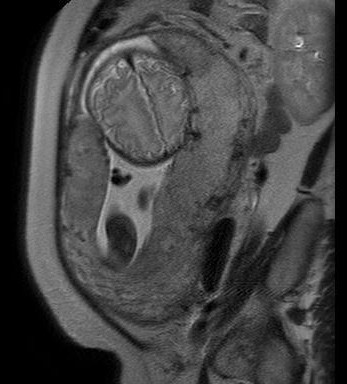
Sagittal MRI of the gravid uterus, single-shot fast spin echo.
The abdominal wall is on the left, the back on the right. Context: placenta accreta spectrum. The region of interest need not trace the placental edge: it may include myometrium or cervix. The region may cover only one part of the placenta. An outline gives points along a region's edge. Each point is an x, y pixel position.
Placental region of interest: outline (179, 29) (208, 41) (246, 80) (254, 122) (241, 172) (221, 217) (208, 231) (201, 272) (185, 310) (160, 324) (135, 319) (95, 300) (66, 264) (59, 193) (63, 143) (86, 120) (104, 142) (108, 168) (94, 234) (96, 254) (117, 272) (129, 270) (155, 230) (154, 202) (198, 128) (199, 104) (188, 71) (151, 30).
The region takes up about 19% of the picture's area. It spans about 75% of the picture's height.